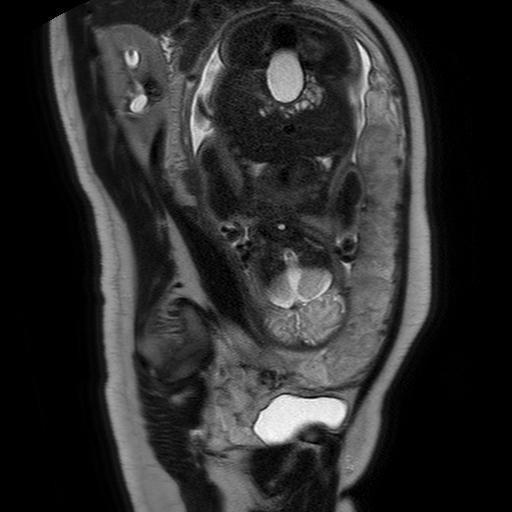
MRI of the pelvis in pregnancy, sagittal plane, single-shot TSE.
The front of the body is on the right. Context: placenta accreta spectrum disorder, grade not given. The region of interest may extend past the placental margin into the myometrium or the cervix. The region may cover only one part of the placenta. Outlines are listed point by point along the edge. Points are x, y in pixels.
- From top to bottom the placental region of interest covers roughly 65% of the picture.
- At its thickest the region measures about 15% of its long extent.
Placental region of interest: outline 378,67 371,71 365,103 369,119 357,156 367,197 351,289 351,319 323,352 301,355 275,348 275,361 283,377 297,388 337,389 360,384 383,349 393,323 406,140 399,94.